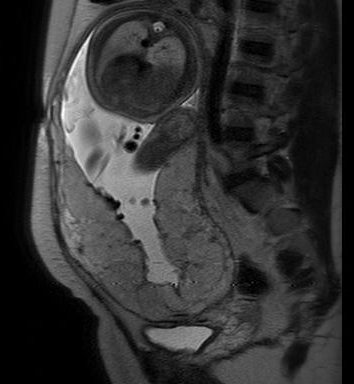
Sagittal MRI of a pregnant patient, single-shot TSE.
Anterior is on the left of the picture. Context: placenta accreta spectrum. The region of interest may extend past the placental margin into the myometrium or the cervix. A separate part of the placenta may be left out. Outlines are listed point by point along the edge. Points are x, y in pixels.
The region of interest for placenta accreta takes up about 14% of the picture's area.
Position of the region of interest for placenta accreta: outline 201,136 197,162 201,191 229,246 231,270 224,298 250,299 257,309 255,327 230,329 138,316 75,260 56,219 54,160 60,144 130,233 130,242 140,250 143,282 176,289 183,273 165,255 154,193 163,165.